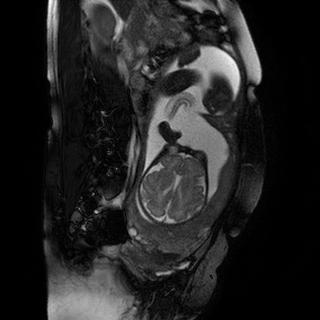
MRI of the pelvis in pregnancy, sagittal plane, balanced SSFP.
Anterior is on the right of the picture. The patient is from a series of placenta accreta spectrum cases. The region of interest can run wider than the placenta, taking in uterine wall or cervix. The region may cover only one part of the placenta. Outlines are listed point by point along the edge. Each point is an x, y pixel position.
Placenta accreta region of interest: outline (230, 154) (210, 203) (200, 215) (186, 224) (174, 227) (150, 224) (138, 213) (134, 188) (127, 195) (124, 211) (132, 237) (129, 242) (121, 245) (120, 251) (127, 266) (136, 271) (168, 269) (171, 263) (178, 265) (201, 245) (230, 193) (235, 176).
- The region spans about 35% of the picture's height.